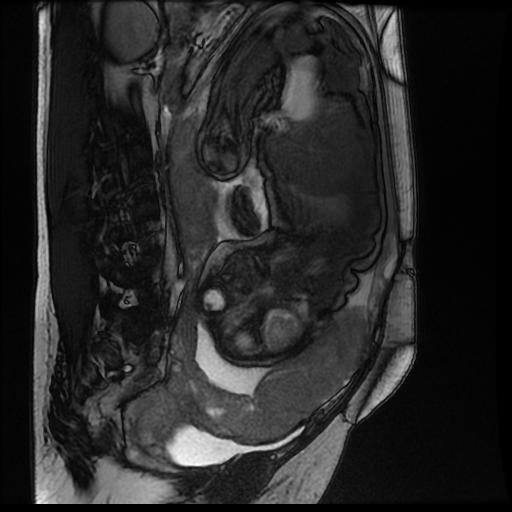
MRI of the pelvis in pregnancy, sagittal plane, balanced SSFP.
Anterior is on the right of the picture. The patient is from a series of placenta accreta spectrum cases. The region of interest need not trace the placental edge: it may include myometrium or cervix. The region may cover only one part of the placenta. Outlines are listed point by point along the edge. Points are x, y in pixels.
{"placental region of interest": "outline (197, 110) (170, 140) (174, 224) (185, 287) (173, 314) (167, 384) (151, 388) (123, 411) (123, 437) (142, 448) (190, 423) (238, 443) (254, 445) (281, 439) (339, 391) (367, 342) (366, 308) (354, 308) (319, 330) (298, 353) (264, 378) (251, 396) (206, 378) (195, 358) (195, 299) (198, 277) (216, 242) (211, 220) (216, 194) (198, 167)"}
The region fills about 8% of the picture. From top to bottom the region covers roughly 65% of the picture.